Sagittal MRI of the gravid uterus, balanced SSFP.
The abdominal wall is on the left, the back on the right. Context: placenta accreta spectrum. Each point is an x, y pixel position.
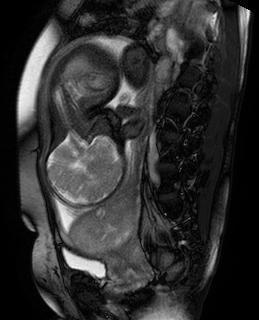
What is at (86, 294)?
Pubic bone.
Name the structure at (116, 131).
Fetal limb.
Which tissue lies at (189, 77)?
Maternal bowel.
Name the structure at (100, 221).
Placenta.
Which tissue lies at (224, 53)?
Paraspinal muscle.